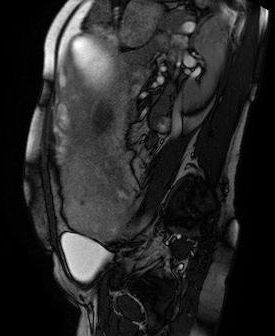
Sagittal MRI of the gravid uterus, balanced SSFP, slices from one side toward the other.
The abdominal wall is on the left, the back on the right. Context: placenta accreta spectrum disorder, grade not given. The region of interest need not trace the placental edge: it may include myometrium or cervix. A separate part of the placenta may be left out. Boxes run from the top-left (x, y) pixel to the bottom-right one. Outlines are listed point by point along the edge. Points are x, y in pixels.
Image 1: placental region of interest, box (52, 48) to (138, 245).
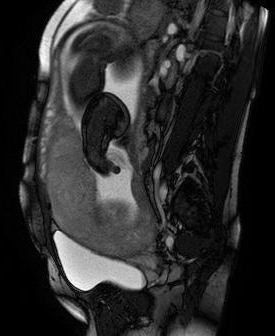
Image 2: region of interest, outline 63,110 79,137 88,173 93,177 92,213 99,227 117,231 134,226 140,202 131,182 134,172 142,172 158,227 152,242 139,253 124,258 107,256 73,239 55,221 41,183 39,154 47,120.
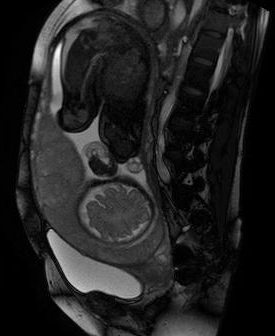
Image 3: region of interest, outline 47,112 83,167 72,206 78,227 101,246 132,247 150,235 164,211 170,241 167,278 151,284 140,280 132,269 94,259 69,243 45,218 33,188 29,149 35,121.
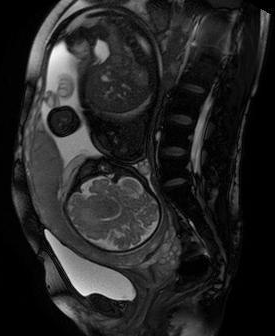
Image 4: region of interest, outline 27,128 48,134 55,143 62,158 62,171 55,197 73,232 96,251 118,256 142,250 162,227 164,198 176,221 182,242 178,265 167,280 150,290 123,271 93,261 66,246 43,224 35,211 26,176 24,131.
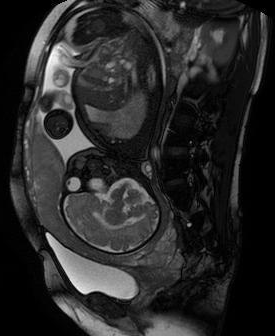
Image 5: region of interest, outline 33,117 63,160 54,205 71,235 104,255 122,257 142,249 157,235 162,222 161,206 152,185 152,181 157,179 175,215 183,244 182,253 186,260 179,277 168,286 148,293 129,269 83,256 45,229 27,199 23,178 24,129 27,120.
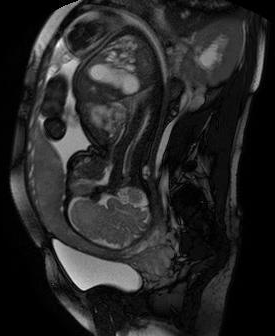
Image 6: region of interest, outline 36,124 41,134 54,148 60,163 62,173 60,212 63,221 74,237 91,246 118,252 137,245 148,233 163,224 160,240 131,258 110,259 83,252 59,240 51,233 45,227 32,201 27,174 27,148.
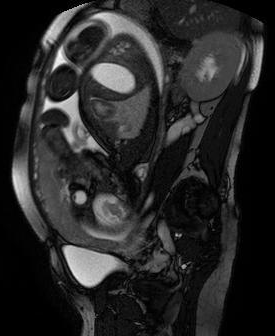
Image 7: region of interest, outline 36,128 39,138 57,160 58,177 64,185 69,214 95,240 107,240 116,243 114,249 71,243 53,227 35,193 33,145.
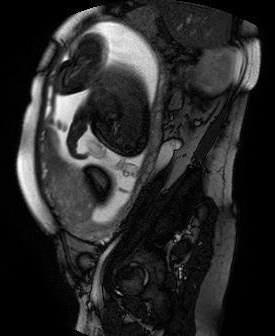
Image 8: region of interest, outline 68,166 73,166 81,173 86,195 93,206 89,213 92,220 103,222 115,218 114,229 103,242 95,242 70,232 53,210 46,195 53,177.
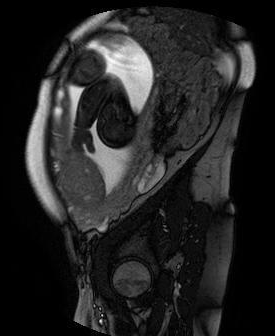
Image 9: region of interest, box (50, 151) to (104, 218).
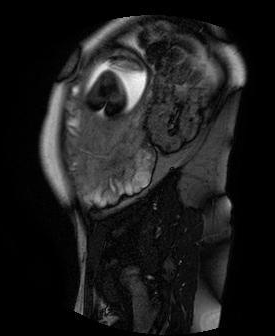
Image 10: region of interest, box (66, 92) to (148, 192).
The region is largest on image 1.